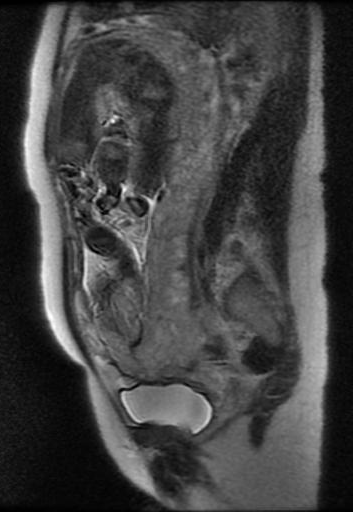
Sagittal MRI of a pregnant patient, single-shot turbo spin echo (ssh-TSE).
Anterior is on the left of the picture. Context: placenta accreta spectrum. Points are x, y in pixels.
Paraspinal muscle: (269, 37).
Fetal limb: (90, 73).
Rectum or sigmoid colon: (262, 357).
Maternal bladder: (149, 402).
Subcutaneous fat: (255, 472).